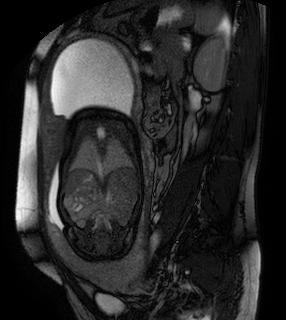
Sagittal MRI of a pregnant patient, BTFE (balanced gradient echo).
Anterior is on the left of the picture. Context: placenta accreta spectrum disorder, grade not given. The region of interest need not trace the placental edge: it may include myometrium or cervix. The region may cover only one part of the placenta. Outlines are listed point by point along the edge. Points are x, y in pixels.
Position of the placenta accreta region of interest: outline (150, 203) (151, 215) (146, 261) (141, 274) (128, 285) (109, 291) (84, 280) (72, 272) (57, 257) (50, 243) (45, 215) (56, 226) (60, 237) (80, 261) (85, 263) (106, 263) (122, 260) (133, 248) (141, 220).
Measurements: The region spans about 30% of the picture's height.